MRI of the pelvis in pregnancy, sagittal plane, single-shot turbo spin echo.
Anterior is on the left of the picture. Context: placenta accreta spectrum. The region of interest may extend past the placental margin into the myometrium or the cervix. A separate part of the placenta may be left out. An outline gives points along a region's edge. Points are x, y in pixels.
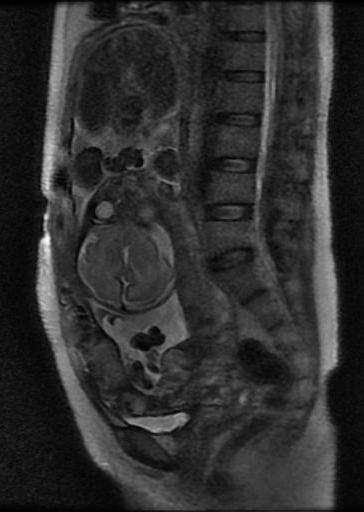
The region of interest for placenta accreta fills about 8% of the picture.
{"region of interest for placenta accreta": "outline 185,193 204,273 232,305 241,396 227,405 125,416 110,404 79,356 73,303 63,293 60,251 74,223 72,245 83,293 133,383 142,392 156,392 165,352 185,342 190,333 178,297 169,214 169,203"}